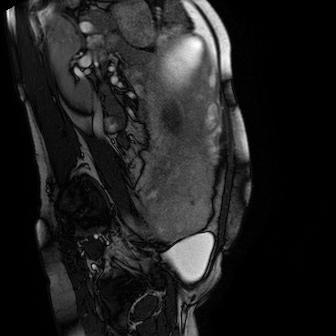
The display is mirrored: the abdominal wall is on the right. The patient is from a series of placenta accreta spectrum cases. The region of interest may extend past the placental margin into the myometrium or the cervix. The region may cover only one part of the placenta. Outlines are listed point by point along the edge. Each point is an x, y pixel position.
Placental MRI, sagittal.
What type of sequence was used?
BTFE (balanced gradient echo).
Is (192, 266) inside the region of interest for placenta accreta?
No, it lies outside the region.
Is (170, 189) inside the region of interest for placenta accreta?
Yes.
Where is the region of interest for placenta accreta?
Region of interest for placenta accreta: outline 204,48 181,104 185,122 177,138 158,121 162,90 155,56 149,57 142,80 147,148 136,192 155,238 168,245 204,226 211,211 222,116 219,80.